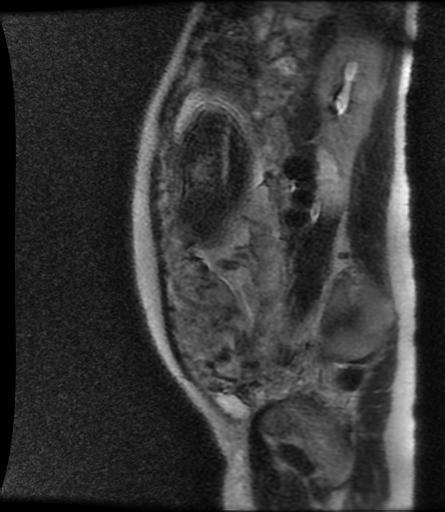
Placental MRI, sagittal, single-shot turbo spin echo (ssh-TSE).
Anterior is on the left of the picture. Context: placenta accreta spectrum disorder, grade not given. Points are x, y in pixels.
Position of the maternal bowel: (243, 32), (233, 79) and (296, 219).
Position of the maternal kidney: (346, 49).
Position of the paraspinal muscle: (365, 228).
Position of the iliopsoas muscle: (306, 289).
Position of the placenta: (245, 346).
Position of the hip or thigh muscle: (267, 480).